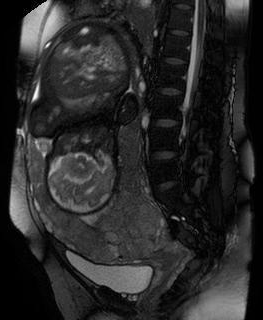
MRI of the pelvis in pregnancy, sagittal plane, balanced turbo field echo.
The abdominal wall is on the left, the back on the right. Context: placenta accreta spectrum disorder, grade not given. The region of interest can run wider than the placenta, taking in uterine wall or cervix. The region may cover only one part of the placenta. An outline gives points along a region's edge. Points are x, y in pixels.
Position of the placental region of interest: outline 138,120 144,140 146,188 171,239 184,247 178,260 161,268 149,263 96,263 70,250 45,227 30,195 26,150 29,132 49,198 64,214 91,227 118,190 119,132.
From top to bottom the region covers roughly 45% of the picture.